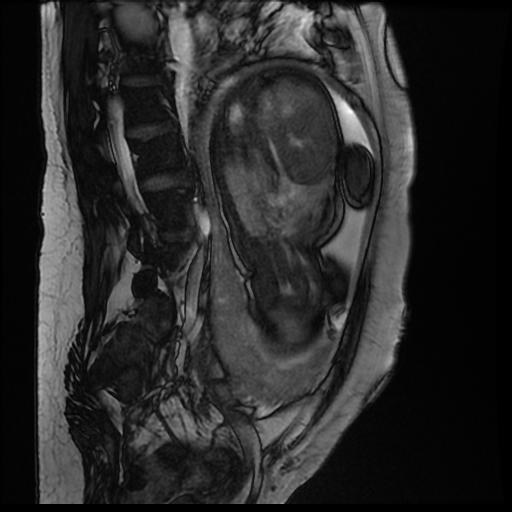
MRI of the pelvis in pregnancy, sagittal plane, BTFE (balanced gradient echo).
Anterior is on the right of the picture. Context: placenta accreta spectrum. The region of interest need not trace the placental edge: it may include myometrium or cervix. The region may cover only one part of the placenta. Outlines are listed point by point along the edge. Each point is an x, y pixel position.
Position of the region of interest for placenta accreta: outline 193,130 211,224 211,341 235,395 251,405 279,405 307,394 325,379 336,341 287,371 276,370 246,342 242,292 215,210 205,144.
- The region spans about 55% of the picture's height.